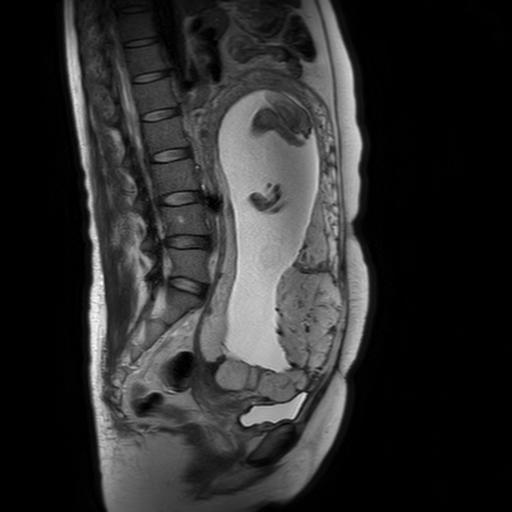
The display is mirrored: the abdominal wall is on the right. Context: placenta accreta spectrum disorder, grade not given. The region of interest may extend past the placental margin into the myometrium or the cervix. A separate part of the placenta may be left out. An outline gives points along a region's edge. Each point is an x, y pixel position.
Placental MRI, sagittal, two sequences at about the same level.
Image 1, single-shot turbo spin echo: placenta accreta region of interest, outline (330, 195) (318, 196) (298, 258) (281, 283) (278, 332) (293, 363) (287, 372) (268, 372) (226, 356) (225, 306) (236, 256) (232, 212) (225, 196) (219, 274) (196, 338) (193, 390) (205, 404) (219, 408) (245, 400) (291, 398) (314, 379) (326, 359) (340, 312) (339, 215).
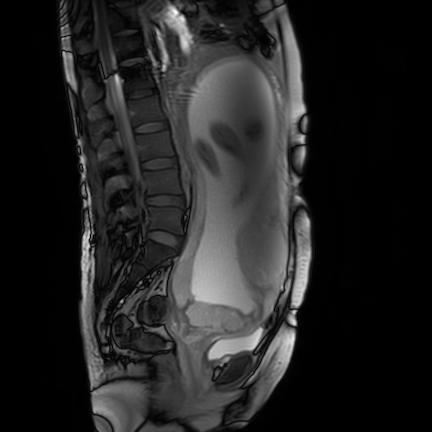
Image 2, BTFE (balanced gradient echo): region of interest, outline (272, 166) (266, 185) (239, 233) (240, 258) (265, 299) (260, 307) (251, 311) (242, 311) (223, 304) (197, 305) (189, 299) (191, 257) (200, 235) (204, 210) (199, 172) (198, 174) (194, 188) (192, 224) (169, 275) (165, 320) (165, 325) (170, 330) (193, 345) (223, 336) (241, 335) (255, 328) (266, 318) (277, 294) (283, 289) (289, 239) (278, 201) (278, 181).